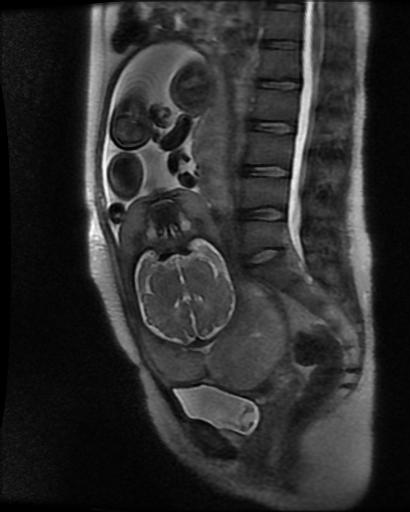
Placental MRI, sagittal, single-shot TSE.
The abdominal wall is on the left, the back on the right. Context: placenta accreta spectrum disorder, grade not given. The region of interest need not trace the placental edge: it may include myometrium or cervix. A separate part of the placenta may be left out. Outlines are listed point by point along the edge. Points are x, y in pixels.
- The placental region of interest is at most about 20% as thick as it is long.
Position of the placental region of interest: outline (227, 67) (236, 243) (245, 273) (279, 301) (290, 332) (284, 364) (301, 374) (298, 394) (283, 402) (229, 390) (209, 377) (164, 378) (135, 332) (134, 324) (157, 343) (203, 356) (226, 338) (243, 310) (242, 279) (229, 240) (202, 187) (193, 149) (199, 122) (217, 98) (220, 72).